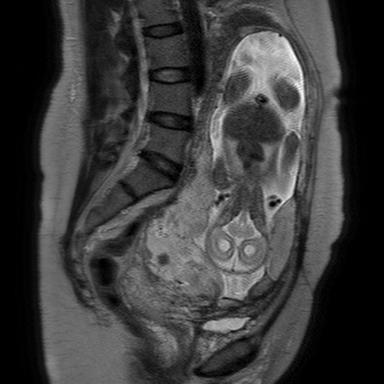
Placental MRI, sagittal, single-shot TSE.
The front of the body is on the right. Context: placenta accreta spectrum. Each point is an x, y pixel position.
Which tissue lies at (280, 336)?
Subcutaneous fat.
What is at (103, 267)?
Rectum or sigmoid colon.
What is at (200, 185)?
Placenta.